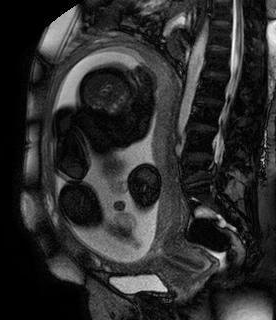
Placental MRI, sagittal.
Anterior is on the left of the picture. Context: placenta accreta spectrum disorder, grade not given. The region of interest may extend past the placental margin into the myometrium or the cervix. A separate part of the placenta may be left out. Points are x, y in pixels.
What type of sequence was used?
Balanced turbo field echo.
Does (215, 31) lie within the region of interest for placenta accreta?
No, it lies outside the region.
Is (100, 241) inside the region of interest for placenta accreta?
No, it lies outside the region.
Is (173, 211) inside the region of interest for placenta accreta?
Yes.